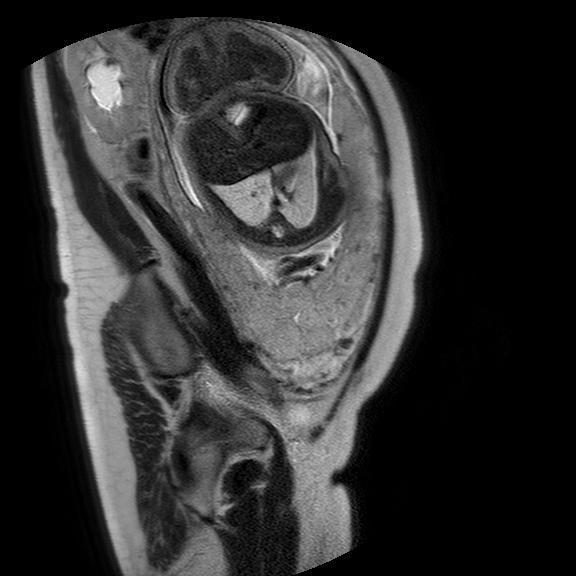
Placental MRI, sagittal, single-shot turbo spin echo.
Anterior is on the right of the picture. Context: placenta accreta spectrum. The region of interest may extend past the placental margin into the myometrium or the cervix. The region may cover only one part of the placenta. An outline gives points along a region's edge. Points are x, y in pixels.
Placenta accreta region of interest: outline (331, 71) (354, 204) (324, 276) (297, 291) (279, 286) (249, 269) (202, 212) (184, 201) (181, 207) (247, 346) (272, 375) (306, 393) (342, 369) (369, 317) (385, 223) (375, 130) (360, 91).
Measurements: The region takes up about 6% of the picture's area. From top to bottom the region covers roughly 55% of the picture.